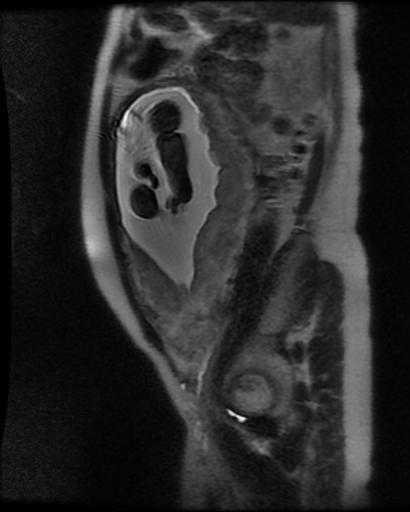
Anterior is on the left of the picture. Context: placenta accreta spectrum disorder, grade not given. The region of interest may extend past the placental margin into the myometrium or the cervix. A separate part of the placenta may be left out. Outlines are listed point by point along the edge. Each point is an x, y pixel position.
Sagittal MRI of the gravid uterus, single-shot turbo spin echo.
Position of the placental region of interest: outline 193,83 220,97 252,143 256,187 220,337 201,364 173,349 145,313 125,272 122,244 122,231 179,291 192,287 197,233 218,207 214,189 227,169 225,161 216,161 212,135 201,125.
The region takes up about 7% of the picture's area.